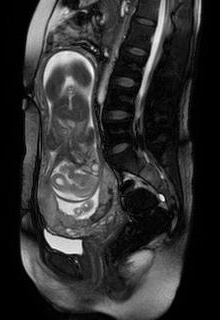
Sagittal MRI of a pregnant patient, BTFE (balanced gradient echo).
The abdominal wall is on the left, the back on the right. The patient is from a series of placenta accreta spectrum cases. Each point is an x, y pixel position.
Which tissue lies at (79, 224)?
Placenta.
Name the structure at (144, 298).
Subcutaneous fat.
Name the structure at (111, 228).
Cervix.
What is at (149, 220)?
Rectum or sigmoid colon.